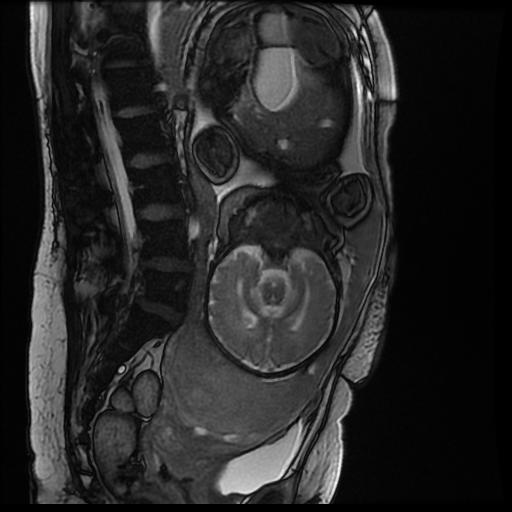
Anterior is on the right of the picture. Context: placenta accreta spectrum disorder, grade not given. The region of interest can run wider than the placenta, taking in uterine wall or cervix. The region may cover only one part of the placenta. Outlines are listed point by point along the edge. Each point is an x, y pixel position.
Sagittal MRI of a pregnant patient, balanced SSFP.
Position of the placental region of interest: outline (372, 205) (347, 239) (348, 284) (336, 329) (306, 370) (278, 383) (239, 368) (212, 336) (204, 316) (212, 250) (198, 241) (193, 292) (166, 353) (171, 403) (154, 425) (154, 444) (170, 473) (211, 471) (283, 436) (303, 412) (370, 289) (379, 255) (378, 208).
The region spans about 55% of the picture's height. It fills about 8% of the picture.